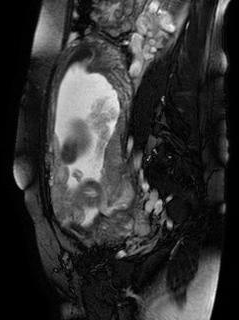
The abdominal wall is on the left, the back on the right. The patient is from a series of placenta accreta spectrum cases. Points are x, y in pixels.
Placental MRI, sagittal, balanced SSFP.
Maternal bowel: (145, 23) and (79, 25).
Amniotic fluid: (90, 88) and (93, 151).
Fetal limb: (97, 121).
Placenta: (129, 213).